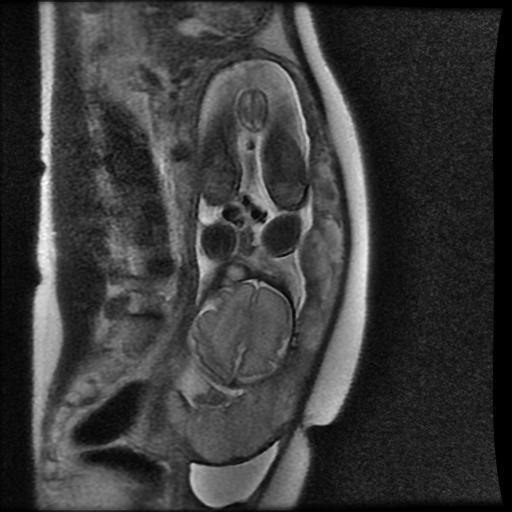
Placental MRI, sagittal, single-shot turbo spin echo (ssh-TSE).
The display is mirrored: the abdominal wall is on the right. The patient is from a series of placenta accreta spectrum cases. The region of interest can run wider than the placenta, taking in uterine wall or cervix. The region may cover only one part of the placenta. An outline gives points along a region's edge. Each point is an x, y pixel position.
The placental region of interest fills about 6% of the picture. From top to bottom the region covers roughly 50% of the picture.
Placental region of interest: outline 326,220 304,238 309,298 289,370 227,410 192,409 167,387 148,386 132,432 141,450 160,459 220,465 265,448 280,433 311,381 344,268 341,233.